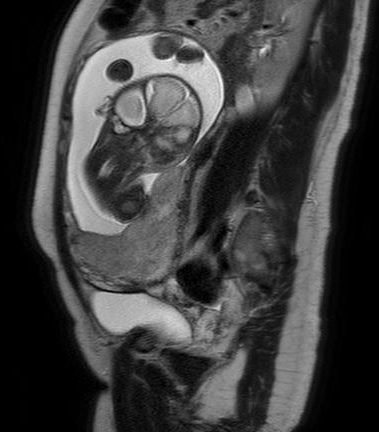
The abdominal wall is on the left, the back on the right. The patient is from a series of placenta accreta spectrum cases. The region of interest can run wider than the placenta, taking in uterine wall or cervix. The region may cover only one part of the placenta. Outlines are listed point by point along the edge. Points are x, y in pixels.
Sagittal MRI of a pregnant patient.
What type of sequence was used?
Single-shot turbo spin echo (ssh-TSE).
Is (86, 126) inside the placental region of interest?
No, it is outside.
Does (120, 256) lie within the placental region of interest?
Yes, it is inside.
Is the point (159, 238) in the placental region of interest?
Yes, it lies within the region.
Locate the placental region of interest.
Placental region of interest: outline 177,166 195,167 170,277 136,291 97,288 75,266 67,235 78,230 106,237 123,232 144,213 153,182.